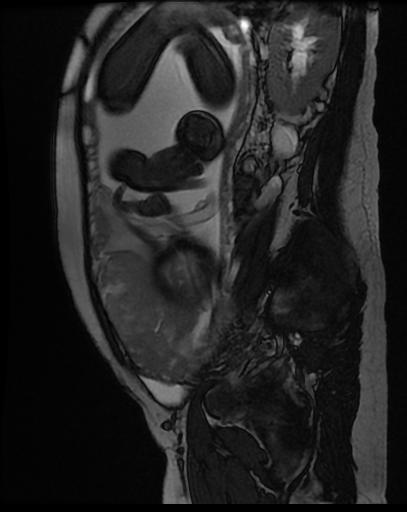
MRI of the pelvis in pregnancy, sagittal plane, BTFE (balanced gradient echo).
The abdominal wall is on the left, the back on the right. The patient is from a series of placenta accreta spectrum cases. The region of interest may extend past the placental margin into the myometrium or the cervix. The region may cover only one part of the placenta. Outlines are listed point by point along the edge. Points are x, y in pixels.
The placental region of interest fills about 6% of the picture.
Placental region of interest: outline 93,190 105,192 117,216 149,248 154,280 176,310 196,316 196,338 212,325 220,298 232,296 220,338 191,382 168,385 140,368 113,322 93,281.